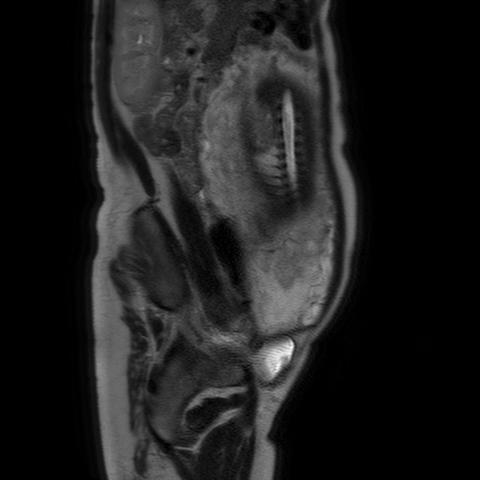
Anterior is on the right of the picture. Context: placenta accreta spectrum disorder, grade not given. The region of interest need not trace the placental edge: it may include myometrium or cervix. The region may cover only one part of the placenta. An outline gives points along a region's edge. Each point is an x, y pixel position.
Sagittal MRI of the gravid uterus, single-shot TSE.
Position of the region of interest for placenta accreta: outline 222,67 201,110 198,148 206,194 236,224 253,298 278,333 319,317 334,267 334,203 325,183 310,212 290,231 275,241 260,239 236,142 236,81.
Measurements: From top to bottom the region covers roughly 55% of the picture. It fills about 6% of the picture.